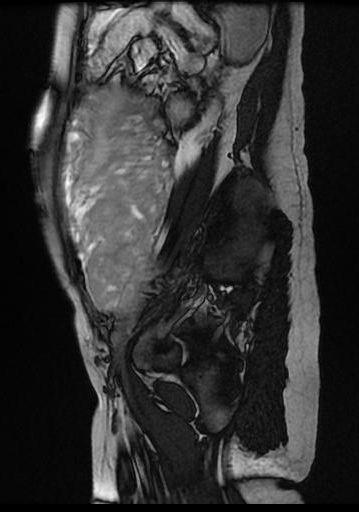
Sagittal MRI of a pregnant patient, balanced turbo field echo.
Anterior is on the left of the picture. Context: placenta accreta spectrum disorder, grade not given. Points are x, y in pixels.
Maternal kidney: (232, 37).
Subcutaneous fat: (284, 169).
Hip bone: (245, 201) and (227, 264).
Iliopsoas muscle: (196, 208).
Placenta: (101, 221).
Gluteal muscle: (258, 419).
Hip or thigh muscle: (172, 429) and (194, 479).